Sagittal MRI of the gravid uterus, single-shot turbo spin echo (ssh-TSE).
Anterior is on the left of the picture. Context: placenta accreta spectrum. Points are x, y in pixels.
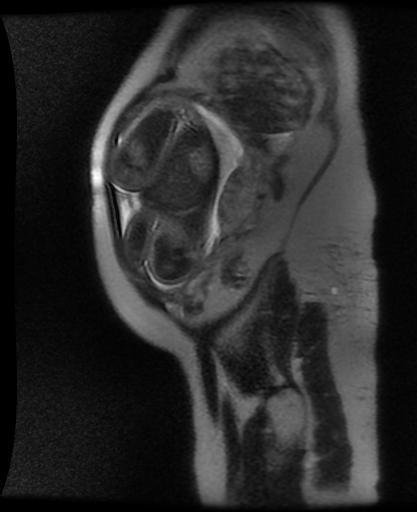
Position of the placenta: (231, 199).
Position of the subcutaneous fat: (348, 215) and (349, 359).
Position of the femoral head: (290, 416).